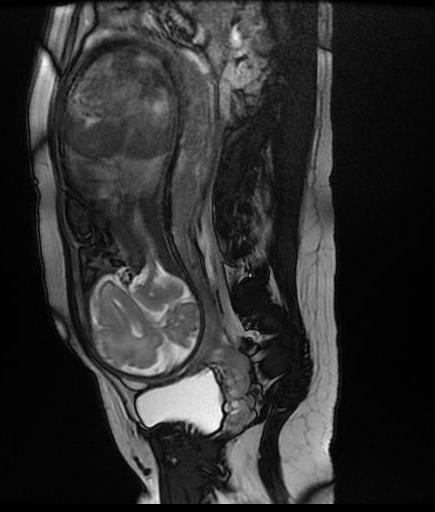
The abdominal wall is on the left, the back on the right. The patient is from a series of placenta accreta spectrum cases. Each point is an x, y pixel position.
Placental MRI, sagittal, BTFE (balanced gradient echo).
Paraspinal muscle: (284, 39).
Placenta: (191, 76) and (186, 194).
Fetal trunk: (110, 98) and (128, 174).
Iliopsoas muscle: (229, 227).
Fetal face or neck: (125, 237).
Subcutaneous fat: (310, 273).
Gluteal muscle: (279, 401).